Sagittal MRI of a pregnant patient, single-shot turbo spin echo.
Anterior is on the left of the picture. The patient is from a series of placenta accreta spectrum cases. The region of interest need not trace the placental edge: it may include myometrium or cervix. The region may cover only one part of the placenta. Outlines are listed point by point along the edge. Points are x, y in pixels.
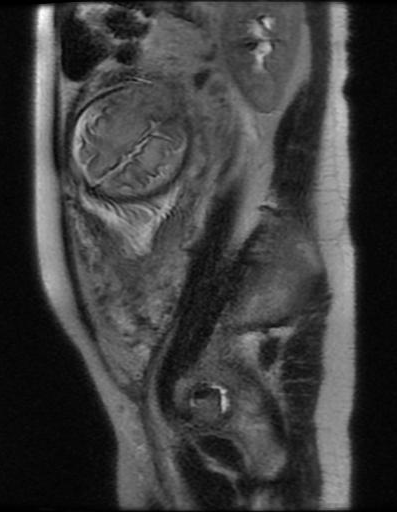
Placental region of interest: outline 198,177 192,264 183,293 154,346 145,351 125,349 105,328 85,294 74,219 64,192 145,257 151,253 162,224 183,198 186,179.
The region spans about 35% of the picture's height. It fills about 6% of the picture.